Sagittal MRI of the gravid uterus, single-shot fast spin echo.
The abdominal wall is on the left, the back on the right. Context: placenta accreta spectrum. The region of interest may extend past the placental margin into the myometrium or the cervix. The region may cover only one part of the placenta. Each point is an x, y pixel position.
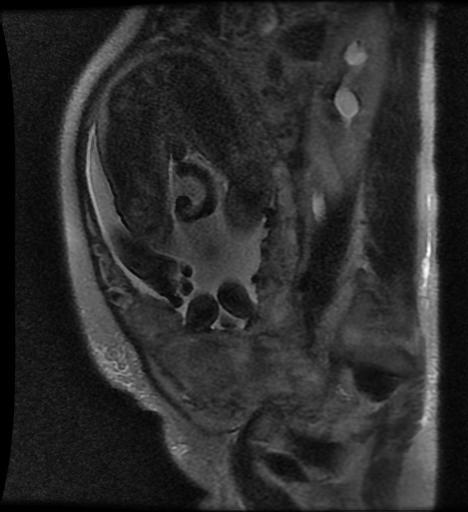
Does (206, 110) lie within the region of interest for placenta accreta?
No, it lies outside the region.
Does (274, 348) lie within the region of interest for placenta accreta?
Yes, it is inside.
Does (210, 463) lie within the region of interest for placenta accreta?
No.